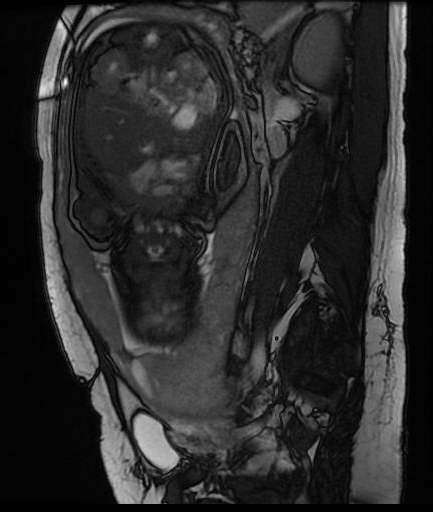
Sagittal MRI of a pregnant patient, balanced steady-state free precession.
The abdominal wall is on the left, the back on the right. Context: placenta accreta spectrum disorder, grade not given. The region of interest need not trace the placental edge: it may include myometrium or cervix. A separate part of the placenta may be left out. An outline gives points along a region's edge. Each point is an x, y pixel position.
Placental region of interest: outline (69, 150) (69, 219) (108, 291) (119, 333) (133, 354) (172, 350) (194, 323) (210, 291) (222, 219) (248, 174) (258, 167) (254, 227) (225, 357) (225, 412) (199, 418) (171, 416) (153, 409) (122, 377) (112, 350) (68, 280) (59, 243) (58, 191) (63, 158).
The region fills about 7% of the picture.